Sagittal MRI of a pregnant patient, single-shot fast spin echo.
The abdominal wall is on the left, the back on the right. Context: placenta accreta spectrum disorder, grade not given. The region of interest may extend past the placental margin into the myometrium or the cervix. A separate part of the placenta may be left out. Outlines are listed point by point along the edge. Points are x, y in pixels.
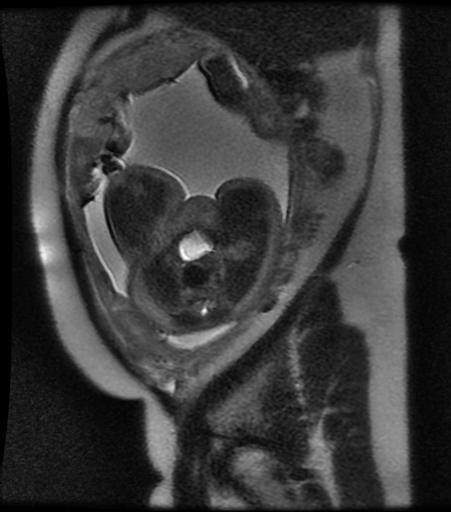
At its thickest the placenta accreta region of interest measures about 15% of its long extent.
Placenta accreta region of interest: outline 183,28 199,31 217,47 203,52 166,81 115,98 108,131 84,173 80,191 88,240 112,294 128,302 130,312 155,337 178,350 171,357 143,359 122,346 90,300 68,220 63,129 74,85 105,57 163,30.